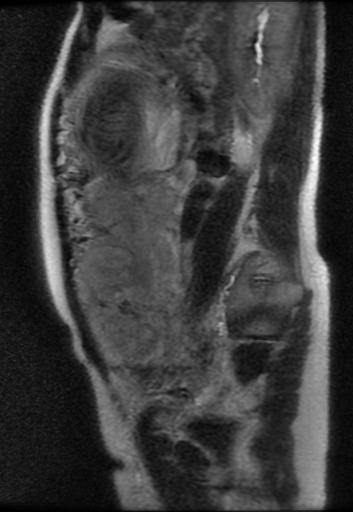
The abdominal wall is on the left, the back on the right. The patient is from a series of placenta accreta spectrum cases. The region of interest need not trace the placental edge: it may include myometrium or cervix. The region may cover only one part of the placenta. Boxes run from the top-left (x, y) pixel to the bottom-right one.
MRI of the pelvis in pregnancy, sagittal plane, single-shot turbo spin echo (ssh-TSE).
- The placental region of interest spans about 45% of the picture's height.
- It fills about 13% of the picture.
Placental region of interest: box (68, 169) to (219, 398).